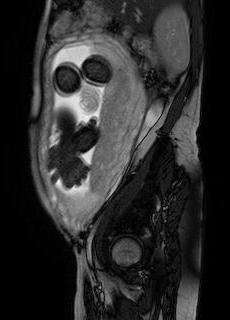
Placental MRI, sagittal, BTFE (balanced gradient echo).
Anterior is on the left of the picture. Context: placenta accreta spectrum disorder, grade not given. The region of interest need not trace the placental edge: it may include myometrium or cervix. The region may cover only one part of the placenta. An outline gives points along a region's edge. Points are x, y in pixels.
- The placenta accreta region of interest takes up about 7% of the picture's area.
- At its thickest the region measures about 25% of its long extent.
Placenta accreta region of interest: outline 107,32 122,43 146,97 141,128 119,183 108,197 103,197 91,188 91,182 102,132 100,112 113,72 98,46 97,34.